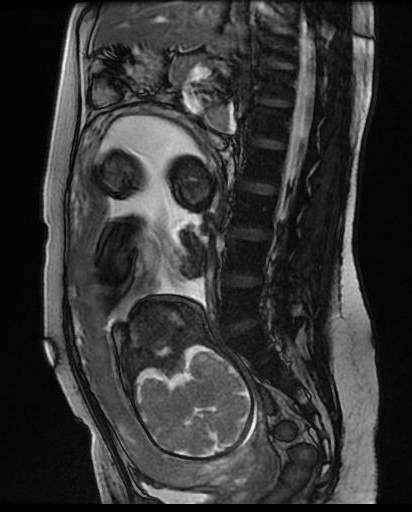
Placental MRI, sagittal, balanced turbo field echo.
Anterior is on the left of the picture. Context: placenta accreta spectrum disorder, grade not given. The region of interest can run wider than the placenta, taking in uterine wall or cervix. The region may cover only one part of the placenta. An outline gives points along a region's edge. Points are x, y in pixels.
Position of the placental region of interest: outline 102,205 89,259 96,302 123,403 148,444 165,455 192,463 220,464 244,451 264,428 276,447 280,463 280,470 271,481 231,492 177,489 152,482 136,468 119,443 77,352 66,268 71,241 89,225 92,213.
- From top to bottom the region covers roughly 55% of the picture.
- It fills about 5% of the picture.